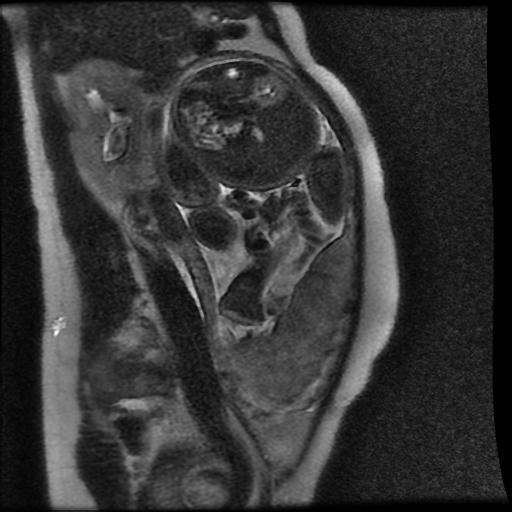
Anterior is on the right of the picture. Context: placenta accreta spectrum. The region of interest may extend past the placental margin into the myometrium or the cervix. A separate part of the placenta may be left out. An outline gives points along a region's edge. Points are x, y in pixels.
Sagittal MRI of a pregnant patient, two sequences at about the same level.
Image 1, single-shot TSE: region of interest for placenta accreta, outline 347,233 316,257 272,333 218,340 212,348 231,401 252,410 296,412 325,391 342,361 354,314 357,261.
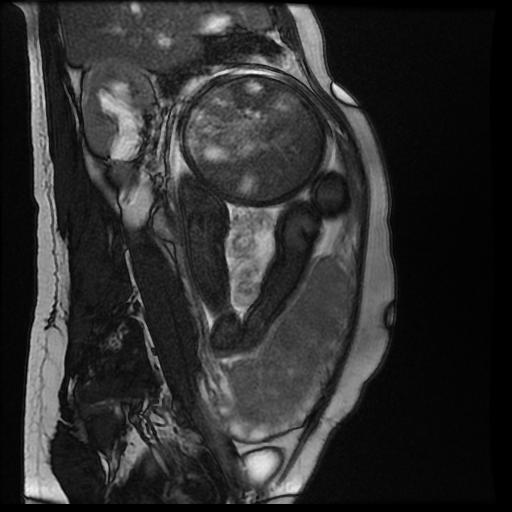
Image 2, BTFE (balanced gradient echo): region of interest, outline 334,257 318,258 294,305 259,345 258,358 207,362 205,380 229,437 259,441 299,427 326,388 357,287 351,268.